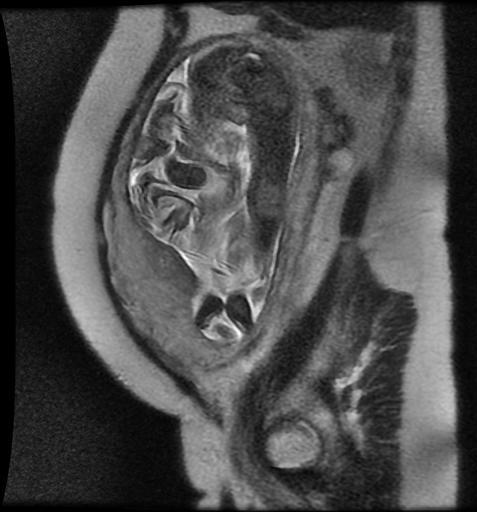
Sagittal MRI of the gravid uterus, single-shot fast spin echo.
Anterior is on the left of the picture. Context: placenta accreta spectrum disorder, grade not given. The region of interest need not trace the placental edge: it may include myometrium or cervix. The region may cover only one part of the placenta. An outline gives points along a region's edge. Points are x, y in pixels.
The region of interest for placenta accreta fills about 7% of the picture.
{"region of interest for placenta accreta": "outline 319,130 322,174 310,218 278,317 260,341 229,365 200,367 149,337 124,304 104,252 104,199 129,132 129,208 194,272 196,319 222,343 239,340 259,313 279,261 293,169"}